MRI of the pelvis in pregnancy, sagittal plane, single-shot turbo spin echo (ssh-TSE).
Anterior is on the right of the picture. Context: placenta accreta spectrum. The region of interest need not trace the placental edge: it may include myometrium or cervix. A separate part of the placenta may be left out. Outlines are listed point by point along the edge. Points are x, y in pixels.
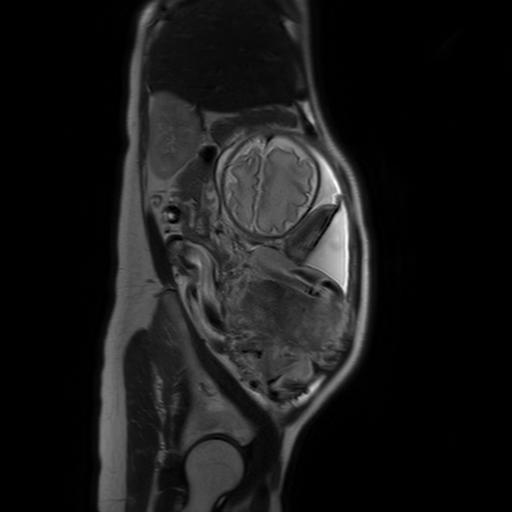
- At its thickest the placenta accreta region of interest measures about 65% of its long extent.
Placenta accreta region of interest: outline 219,220 213,248 234,364 258,394 289,400 335,367 351,325 351,300 320,269 294,265 284,250 268,244 232,239.